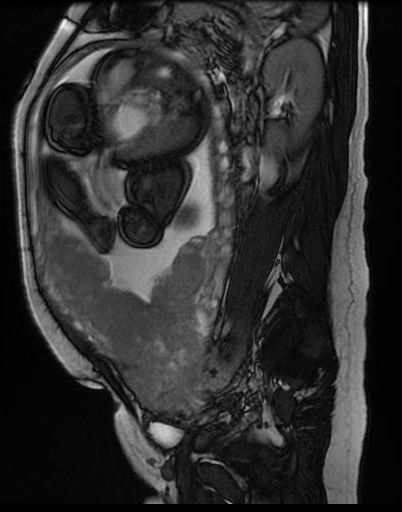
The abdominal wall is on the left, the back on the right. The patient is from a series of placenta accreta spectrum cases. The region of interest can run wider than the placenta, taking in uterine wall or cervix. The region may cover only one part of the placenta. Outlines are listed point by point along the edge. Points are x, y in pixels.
Sagittal MRI of the gravid uterus, balanced SSFP.
Region of interest for placenta accreta: outline 53,220 62,235 75,237 74,250 105,261 101,284 146,305 154,304 154,285 173,273 173,261 189,241 231,233 234,249 203,359 210,391 202,409 175,419 143,407 116,367 51,301 35,265 33,236.
The region fills about 10% of the picture.